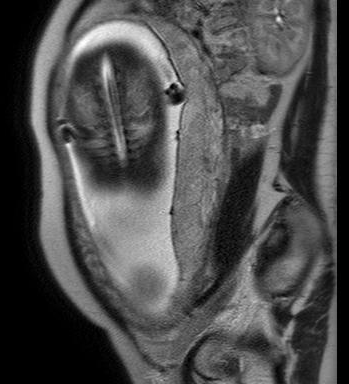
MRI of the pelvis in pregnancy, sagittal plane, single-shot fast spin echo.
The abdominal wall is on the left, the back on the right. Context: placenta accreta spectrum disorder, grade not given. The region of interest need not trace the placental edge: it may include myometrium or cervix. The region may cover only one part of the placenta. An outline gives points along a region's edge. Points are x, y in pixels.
{"placenta accreta region of interest": "outline 152,19 182,25 198,42 215,81 226,120 230,152 220,201 212,277 188,309 176,313 173,298 182,279 177,263 172,210 182,117 188,96 169,48 154,31"}
The region spans about 75% of the picture's height.